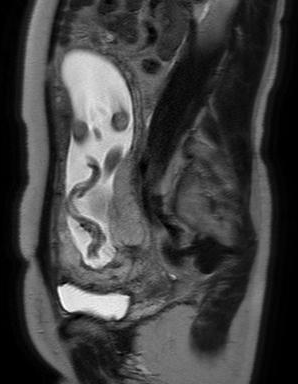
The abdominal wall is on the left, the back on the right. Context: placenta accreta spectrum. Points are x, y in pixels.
MRI of the pelvis in pregnancy, sagittal plane, single-shot fast spin echo.
{"maternal bowel": "(124, 25)", "paraspinal muscle": "(240, 79)", "iliopsoas muscle": "(174, 114)", "subcutaneous fat": "(45, 314)", "gluteal muscle": "(163, 346)"}